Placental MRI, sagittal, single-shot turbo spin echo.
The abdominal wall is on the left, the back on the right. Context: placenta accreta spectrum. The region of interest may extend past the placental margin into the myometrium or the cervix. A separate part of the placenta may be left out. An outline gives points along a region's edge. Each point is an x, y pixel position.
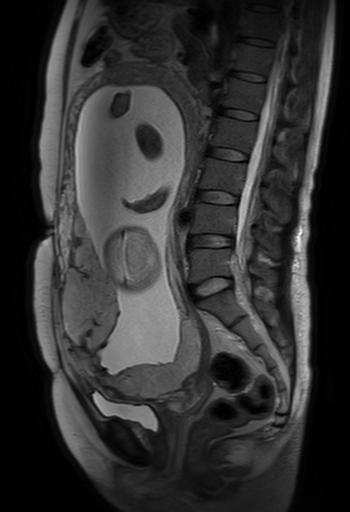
Position of the region of interest for placenta accreta: outline 67,197 115,293 116,316 96,351 111,374 174,360 181,335 178,305 205,332 208,356 204,371 210,383 193,404 179,412 173,414 156,402 121,399 103,392 71,351 60,324 57,255 58,210.
From top to bottom the region covers roughly 40% of the picture. It takes up about 7% of the picture's area.